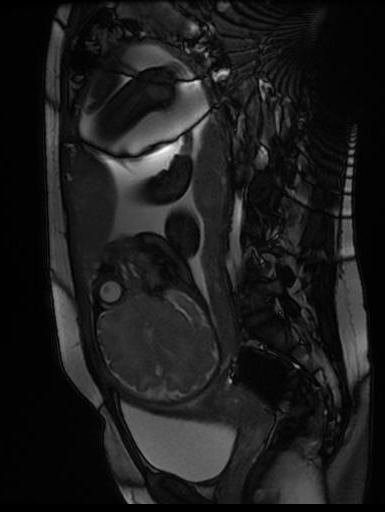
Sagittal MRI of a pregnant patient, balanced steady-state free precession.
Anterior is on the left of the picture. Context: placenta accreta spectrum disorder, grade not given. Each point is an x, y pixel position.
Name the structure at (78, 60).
Maternal bowel.
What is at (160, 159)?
Amniotic fluid.
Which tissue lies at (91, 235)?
Placenta.
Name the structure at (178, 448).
Maternal bladder.